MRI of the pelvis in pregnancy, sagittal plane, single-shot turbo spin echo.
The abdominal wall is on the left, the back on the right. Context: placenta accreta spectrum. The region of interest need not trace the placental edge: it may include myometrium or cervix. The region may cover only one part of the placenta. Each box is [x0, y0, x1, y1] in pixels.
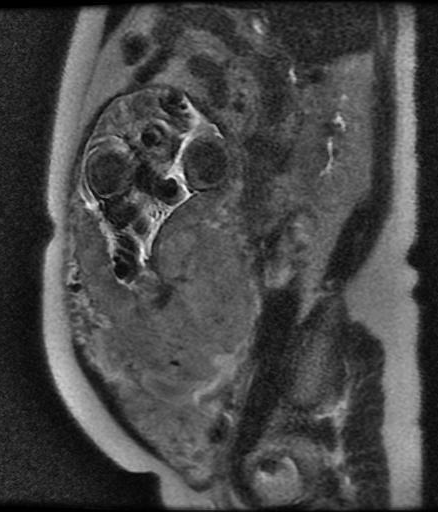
- The placental region of interest takes up about 15% of the picture's area.
Placental region of interest: box [70, 181, 261, 461].